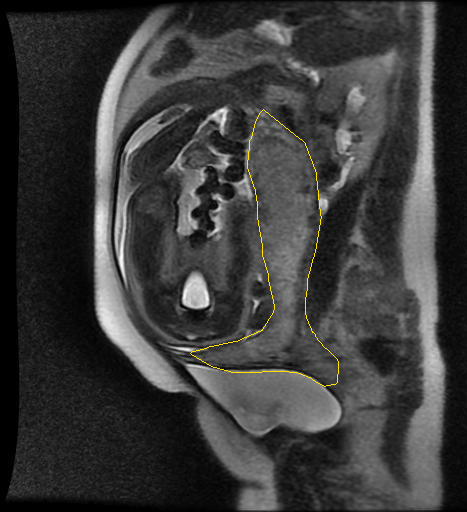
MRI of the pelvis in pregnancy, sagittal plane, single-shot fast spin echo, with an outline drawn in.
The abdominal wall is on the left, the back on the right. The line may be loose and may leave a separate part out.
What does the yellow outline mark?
The placental region of interest. It spans about 55% of the picture's height. It fills about 6% of the picture.